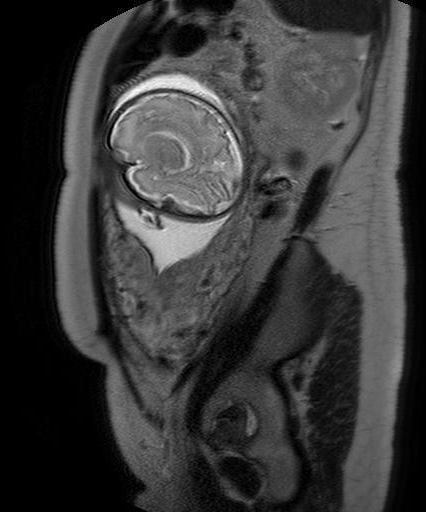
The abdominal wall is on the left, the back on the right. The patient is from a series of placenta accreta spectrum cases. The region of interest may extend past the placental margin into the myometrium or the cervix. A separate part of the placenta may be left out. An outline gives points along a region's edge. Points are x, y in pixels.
MRI of the pelvis in pregnancy, sagittal plane, single-shot turbo spin echo.
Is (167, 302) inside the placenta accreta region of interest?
Yes.
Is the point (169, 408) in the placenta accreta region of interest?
No, it is outside.
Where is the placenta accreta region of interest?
Placenta accreta region of interest: outline (227, 226) (239, 250) (237, 263) (197, 344) (180, 357) (149, 352) (122, 325) (113, 299) (108, 260) (119, 230) (140, 245) (157, 276) (201, 257).